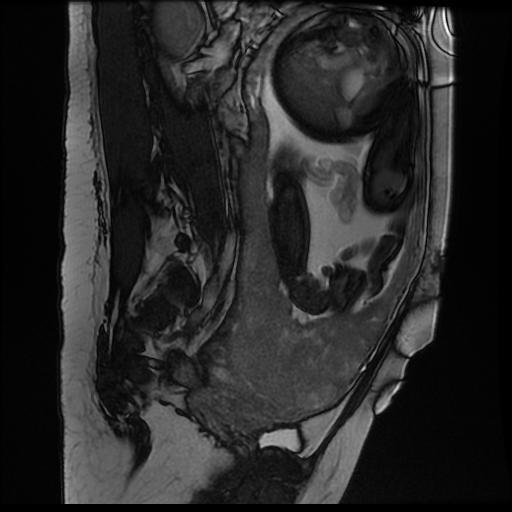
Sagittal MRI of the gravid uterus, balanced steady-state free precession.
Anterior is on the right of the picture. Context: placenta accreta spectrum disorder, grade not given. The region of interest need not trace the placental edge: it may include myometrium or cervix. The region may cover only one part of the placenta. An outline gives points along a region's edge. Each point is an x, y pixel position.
The placenta accreta region of interest fills about 10% of the picture. From top to bottom the region covers roughly 65% of the picture.
{"placenta accreta region of interest": "outline (260, 105) (249, 115) (238, 183) (241, 246) (234, 300) (200, 352) (208, 381) (189, 395) (193, 416) (216, 440) (240, 442) (337, 402) (382, 340) (425, 244) (423, 202) (401, 261) (373, 304) (296, 323) (277, 286) (271, 254) (264, 172) (269, 125)"}